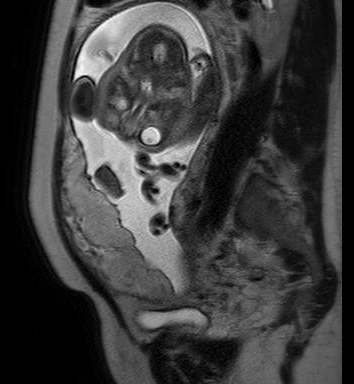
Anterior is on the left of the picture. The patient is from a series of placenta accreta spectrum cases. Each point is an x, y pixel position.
Sagittal MRI of the gravid uterus, single-shot turbo spin echo (ssh-TSE).
Position of the amniotic fluid: (113, 30).
Position of the fetal limb: (84, 99).
Position of the iliopsoas muscle: (237, 142) and (207, 210).
Position of the gluteal muscle: (295, 260).
Position of the placenta: (124, 263).
Position of the pubic bone: (167, 340).
Position of the hip or thigh muscle: (217, 355).